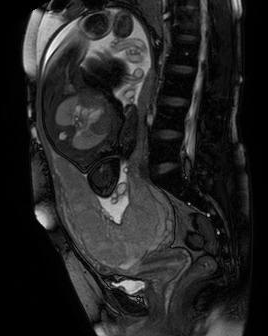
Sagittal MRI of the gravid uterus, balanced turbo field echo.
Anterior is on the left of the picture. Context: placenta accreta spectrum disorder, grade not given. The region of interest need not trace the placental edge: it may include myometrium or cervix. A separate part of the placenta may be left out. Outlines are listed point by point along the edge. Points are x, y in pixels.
- The placenta accreta region of interest fills about 12% of the picture.
- From top to bottom the region covers roughly 65% of the picture.
Placenta accreta region of interest: outline 152,68 153,94 145,120 146,168 173,209 170,245 185,248 191,258 182,277 160,284 134,275 106,275 88,262 58,215 49,165 55,153 66,161 88,184 103,213 119,224 130,199 128,165 138,143 141,92.